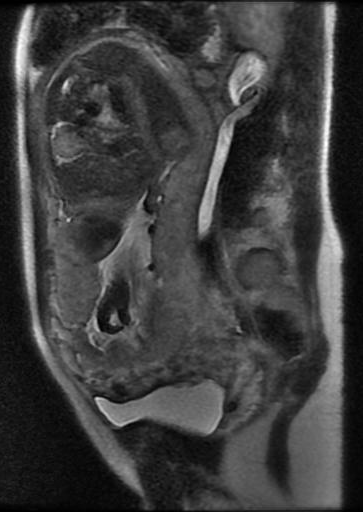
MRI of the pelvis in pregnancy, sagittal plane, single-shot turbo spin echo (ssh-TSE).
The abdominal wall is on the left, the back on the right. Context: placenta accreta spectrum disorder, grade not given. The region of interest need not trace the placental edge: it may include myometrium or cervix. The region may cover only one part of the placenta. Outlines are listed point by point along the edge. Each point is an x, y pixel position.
- The placental region of interest spans about 70% of the picture's height.
Placental region of interest: outline 154,47 183,65 206,103 214,142 198,206 195,261 202,280 230,308 232,328 225,353 209,371 119,402 79,379 58,347 47,317 42,240 59,209 69,261 95,269 97,291 85,325 97,353 116,342 136,351 151,343 156,219 171,175 194,152 192,120 155,61.